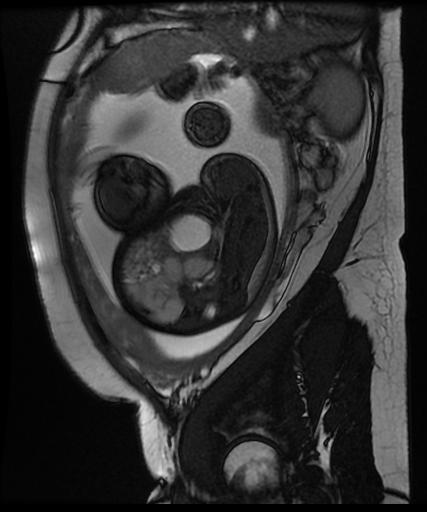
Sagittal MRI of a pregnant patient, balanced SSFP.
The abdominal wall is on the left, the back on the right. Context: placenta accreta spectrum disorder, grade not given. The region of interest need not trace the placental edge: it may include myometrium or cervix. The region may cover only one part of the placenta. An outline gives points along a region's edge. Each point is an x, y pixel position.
- The placental region of interest spans about 70% of the picture's height.
- It fills about 6% of the picture.
Placental region of interest: outline (175, 27) (200, 30) (214, 37) (225, 48) (225, 54) (195, 52) (144, 88) (102, 89) (88, 105) (70, 201) (70, 217) (77, 239) (113, 310) (129, 314) (137, 321) (161, 353) (188, 365) (175, 394) (167, 397) (132, 369) (109, 341) (86, 302) (66, 241) (54, 180) (54, 155) (56, 123) (81, 81) (129, 38).